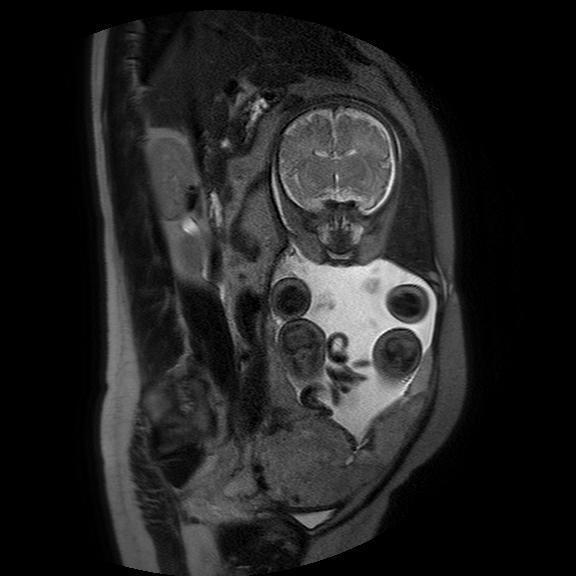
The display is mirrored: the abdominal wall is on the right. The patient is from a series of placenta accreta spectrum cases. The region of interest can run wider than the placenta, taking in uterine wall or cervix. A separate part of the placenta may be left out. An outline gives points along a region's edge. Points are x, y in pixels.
MRI of the pelvis in pregnancy, sagittal plane, single-shot turbo spin echo (ssh-TSE).
From top to bottom the region of interest for placenta accreta covers roughly 30% of the picture.
{"region of interest for placenta accreta": "outline (264, 330) (268, 409) (252, 454) (258, 489) (267, 504) (293, 509) (325, 506) (381, 474) (398, 450) (421, 408) (430, 352) (409, 390) (377, 416) (357, 449) (331, 420) (297, 407) (279, 375) (271, 337)"}